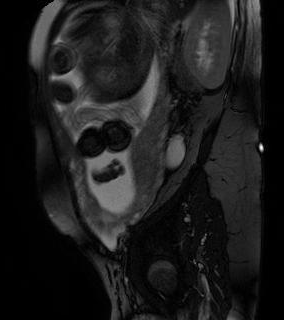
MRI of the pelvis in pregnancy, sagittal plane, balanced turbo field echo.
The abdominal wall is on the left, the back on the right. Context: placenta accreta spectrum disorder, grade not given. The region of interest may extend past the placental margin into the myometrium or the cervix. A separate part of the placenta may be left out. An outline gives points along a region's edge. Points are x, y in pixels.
Position of the placental region of interest: outline 162,78 168,99 162,181 153,201 138,221 125,223 123,232 116,238 116,249 112,250 105,246 85,221 79,208 72,175 72,158 75,156 85,165 86,192 96,199 97,204 110,214 124,213 134,204 133,144 151,116.
The region spans about 55% of the picture's height.